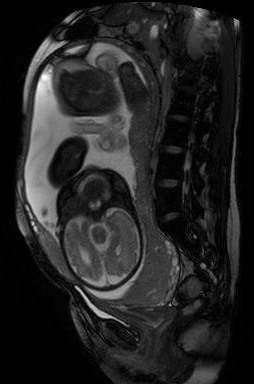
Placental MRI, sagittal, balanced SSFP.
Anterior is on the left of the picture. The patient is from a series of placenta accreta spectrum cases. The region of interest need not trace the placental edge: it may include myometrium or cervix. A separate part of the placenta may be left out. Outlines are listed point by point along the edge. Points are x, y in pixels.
Position of the region of interest for placenta accreta: outline 42,229 51,235 65,260 68,270 77,279 79,284 65,278 54,265 42,246 39,235.
The region spans about 15% of the picture's height.